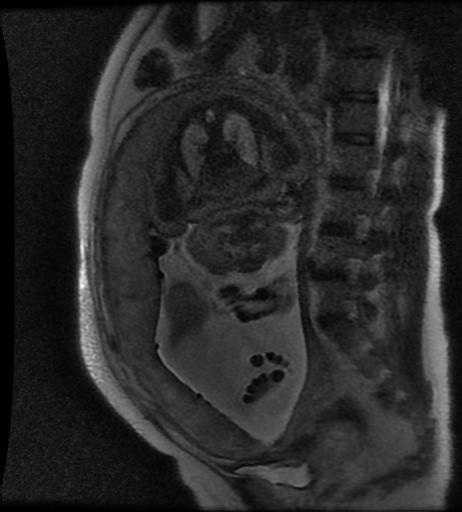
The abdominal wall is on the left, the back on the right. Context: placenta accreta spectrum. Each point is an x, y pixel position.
MRI of the pelvis in pregnancy, sagittal plane, single-shot fast spin echo.
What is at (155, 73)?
Maternal bowel.
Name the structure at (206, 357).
Amniotic fluid.
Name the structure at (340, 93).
Maternal vertebral body.
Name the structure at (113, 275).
Placenta.